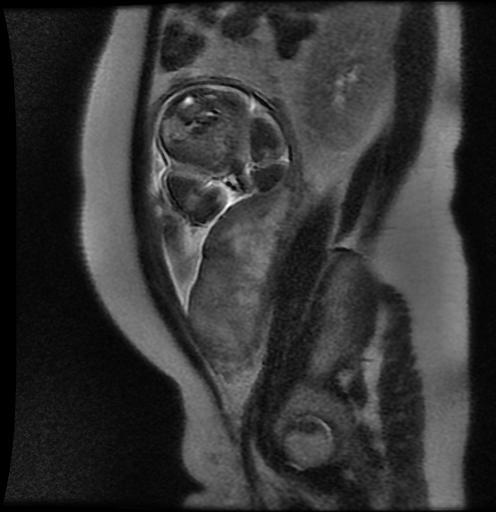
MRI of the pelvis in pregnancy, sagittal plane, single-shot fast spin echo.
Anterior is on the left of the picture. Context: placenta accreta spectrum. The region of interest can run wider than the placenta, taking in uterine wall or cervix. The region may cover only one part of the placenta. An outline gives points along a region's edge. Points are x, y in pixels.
{"region of interest for placenta accreta": "outline 302,178 259,348 246,366 222,372 189,327 189,302 212,231 244,197 272,194"}
The region takes up about 5% of the picture's area.